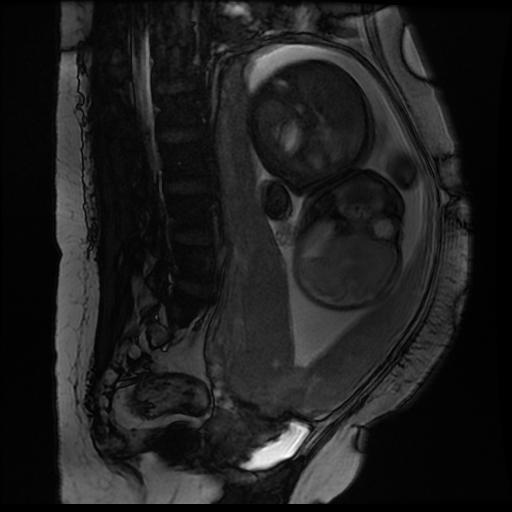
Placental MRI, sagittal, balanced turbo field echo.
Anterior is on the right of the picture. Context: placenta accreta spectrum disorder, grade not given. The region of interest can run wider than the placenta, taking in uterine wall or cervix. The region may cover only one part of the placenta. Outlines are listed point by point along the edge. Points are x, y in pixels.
{"region of interest for placenta accreta": "outline (227, 63) (220, 79) (219, 167) (231, 257) (208, 328) (212, 395) (201, 452) (236, 464) (281, 433) (292, 407) (320, 418) (372, 375) (427, 291) (437, 238) (434, 227) (399, 288) (317, 363) (296, 370) (283, 264) (252, 179) (238, 74)"}
The region takes up about 11% of the picture's area.